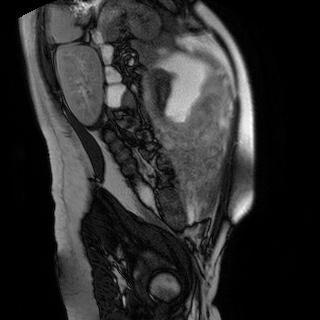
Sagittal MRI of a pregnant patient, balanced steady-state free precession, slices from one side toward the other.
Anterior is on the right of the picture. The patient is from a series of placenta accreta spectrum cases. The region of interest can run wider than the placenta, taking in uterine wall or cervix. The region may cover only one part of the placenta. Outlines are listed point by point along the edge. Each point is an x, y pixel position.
Image 1: placenta accreta region of interest, outline 224,71 209,77 188,119 180,123 160,117 148,81 145,83 148,109 157,139 175,171 174,183 187,224 206,218 220,187 234,114 234,96.
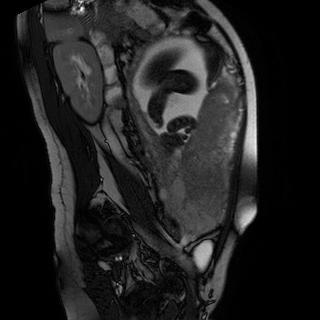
Image 2: region of interest, outline 229,83 210,90 195,131 178,155 170,154 128,96 156,195 167,213 192,237 214,229 226,215 244,114 242,96.
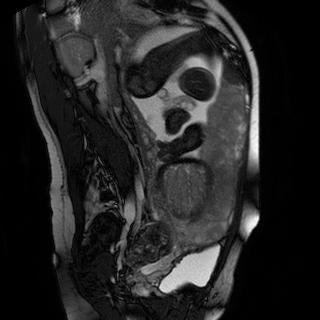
Image 3: region of interest, outline 225,82 208,111 202,155 211,163 215,183 208,208 193,223 173,219 176,238 184,245 202,246 218,240 229,227 236,204 249,90.
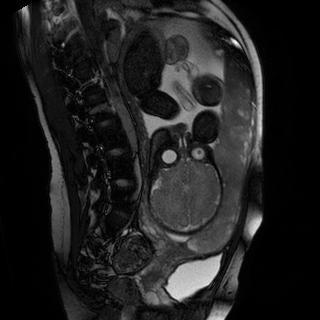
Image 4: region of interest, outline 235,84 227,85 221,137 214,155 224,182 223,206 216,218 191,239 182,243 156,241 151,262 137,276 145,287 160,281 181,259 214,253 226,244 235,228 242,177 250,163 253,124 251,91.
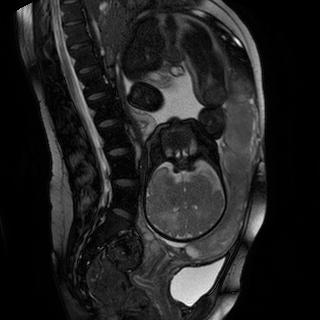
Image 5: region of interest, outline 236,75 230,76 224,139 225,171 232,184 230,209 212,234 186,247 170,249 156,241 149,246 143,266 135,273 142,285 155,288 180,264 214,261 231,246 244,214 257,156 259,122 253,92.
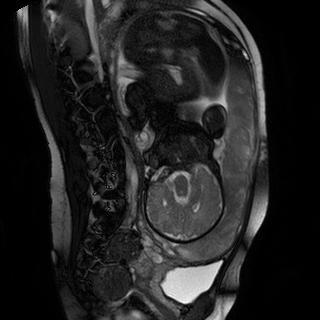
Image 6: region of interest, outline 244,73 230,75 226,96 228,128 224,172 229,206 223,221 212,233 199,241 177,248 177,256 185,263 209,262 228,252 242,227 259,143 252,84 248,74.
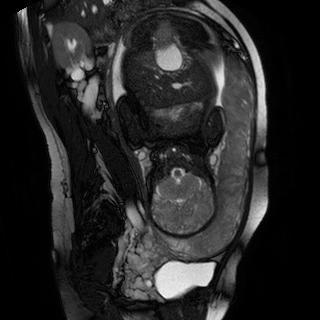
Image 7: region of interest, outline 228,67 225,67 227,81 222,93 228,133 220,168 218,211 206,230 189,239 171,238 151,226 172,255 185,261 223,251 232,242 242,222 248,188 254,95 253,84 246,75.
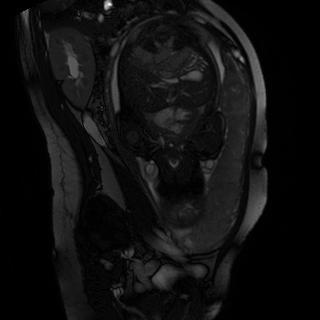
Image 8: region of interest, outline 226,48 220,48 226,70 220,107 227,120 227,140 211,179 206,212 193,232 179,239 186,254 219,248 233,231 241,203 252,108 247,75.
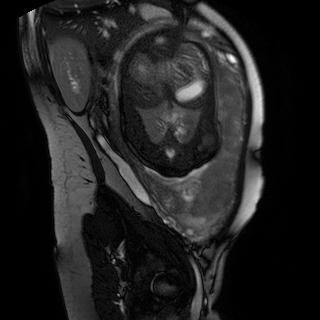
Image 9: region of interest, outline 224,63 217,63 224,113 223,150 220,161 200,179 198,197 187,202 162,184 142,174 140,178 163,220 193,241 204,242 223,227 236,196 247,124 246,98 240,73.
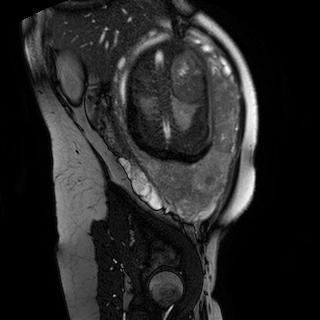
Image 10: region of interest, outline 215,73 210,73 215,96 213,145 201,162 188,168 154,159 129,138 167,212 187,222 206,218 219,204 242,130 237,89.
The region is largest on image 2.